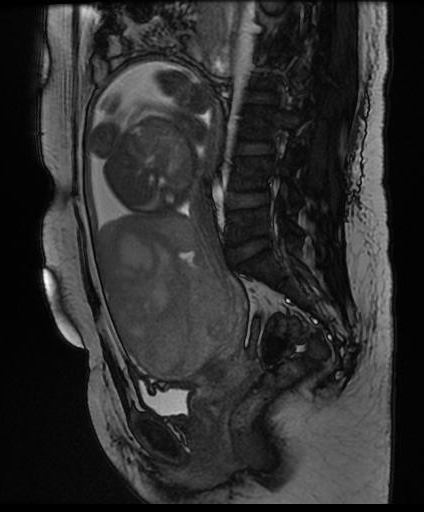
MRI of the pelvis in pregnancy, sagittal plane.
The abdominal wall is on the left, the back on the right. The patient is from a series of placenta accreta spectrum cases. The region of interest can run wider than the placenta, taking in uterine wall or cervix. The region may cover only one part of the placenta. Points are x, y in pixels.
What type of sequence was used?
Balanced turbo field echo.
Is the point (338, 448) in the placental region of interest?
No, it is outside.
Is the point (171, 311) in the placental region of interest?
Yes, it is inside.
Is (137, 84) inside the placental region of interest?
No, it is outside.